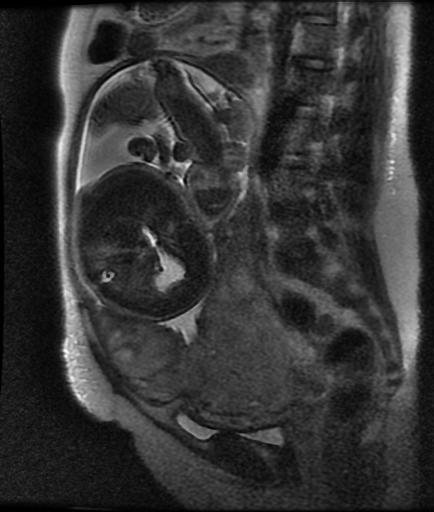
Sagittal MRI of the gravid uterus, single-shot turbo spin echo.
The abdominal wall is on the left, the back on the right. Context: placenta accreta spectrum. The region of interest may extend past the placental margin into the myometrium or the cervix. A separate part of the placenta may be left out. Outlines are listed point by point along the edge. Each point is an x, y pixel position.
Measurements: At its thickest the region of interest for placenta accreta measures about 45% of its long extent. It spans about 50% of the picture's height.
Region of interest for placenta accreta: outline 253,185 255,257 271,304 290,332 333,370 316,409 256,430 211,423 184,404 143,400 124,384 86,302 198,342 221,271 221,223.